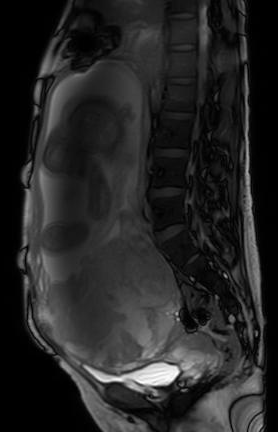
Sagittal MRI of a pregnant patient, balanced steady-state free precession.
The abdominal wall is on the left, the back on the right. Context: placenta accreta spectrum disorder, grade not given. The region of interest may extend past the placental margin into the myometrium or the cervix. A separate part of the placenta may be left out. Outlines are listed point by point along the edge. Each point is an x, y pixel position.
- From top to bottom the placental region of interest covers roughly 40% of the picture.
- At its thickest the region measures about 60% of its long extent.
Placental region of interest: outline 125,208 138,215 173,270 183,298 176,316 184,333 200,330 211,339 210,358 193,376 184,377 178,365 162,359 120,375 107,372 59,350 37,323 36,300 48,294 49,284 79,276 83,259 118,236.